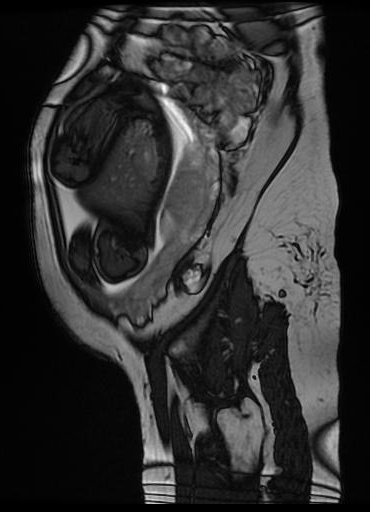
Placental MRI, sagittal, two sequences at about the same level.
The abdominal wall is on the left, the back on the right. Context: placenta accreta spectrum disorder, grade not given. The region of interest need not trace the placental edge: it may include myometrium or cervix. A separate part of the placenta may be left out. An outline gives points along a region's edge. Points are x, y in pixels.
Image 1, BTFE (balanced gradient echo): placenta accreta region of interest, outline 204,125 216,142 214,205 192,249 173,256 161,240 159,212 188,141.
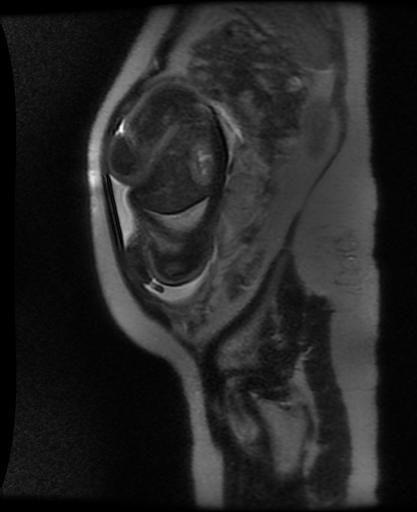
Image 2, single-shot turbo spin echo (ssh-TSE): region of interest, outline 250,132 267,169 263,197 255,225 239,247 224,256 217,251 217,229 234,153.